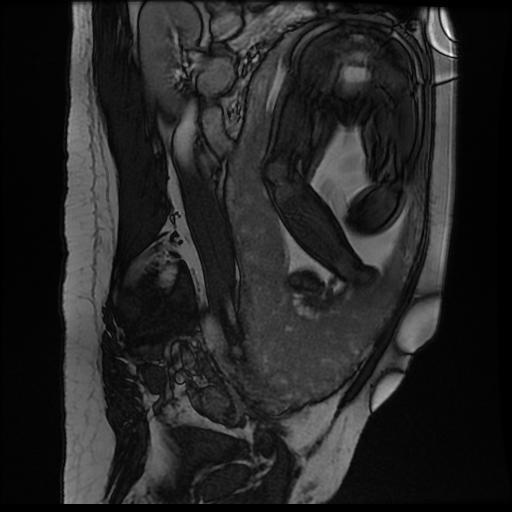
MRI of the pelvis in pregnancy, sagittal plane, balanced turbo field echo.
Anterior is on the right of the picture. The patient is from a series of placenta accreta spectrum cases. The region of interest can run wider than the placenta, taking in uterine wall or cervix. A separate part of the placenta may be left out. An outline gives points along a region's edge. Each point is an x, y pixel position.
- The region of interest for placenta accreta spans about 60% of the picture's height.
Region of interest for placenta accreta: outline 259,110 237,143 223,193 243,283 244,342 236,375 252,407 281,413 317,403 368,353 406,277 421,205 414,203 409,237 371,291 353,294 320,319 294,316 285,298 289,255 256,176 264,135.